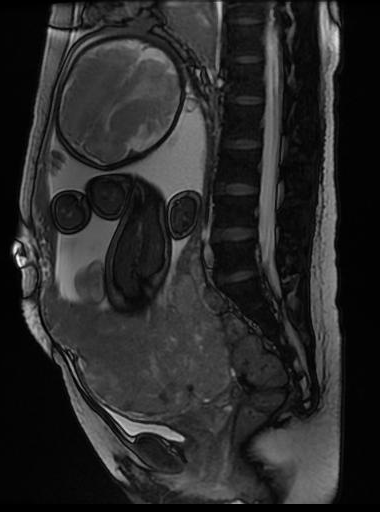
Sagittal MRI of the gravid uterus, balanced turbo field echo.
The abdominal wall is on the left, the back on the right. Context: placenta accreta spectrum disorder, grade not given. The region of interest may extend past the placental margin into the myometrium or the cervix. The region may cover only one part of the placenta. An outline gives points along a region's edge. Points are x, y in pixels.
The placental region of interest takes up about 10% of the picture's area. At its thickest the region measures about 50% of its long extent.
{"placental region of interest": "outline 188,249 187,268 224,337 240,394 234,419 209,441 101,405 50,328 44,307 50,281 68,300 149,320 157,305 169,304"}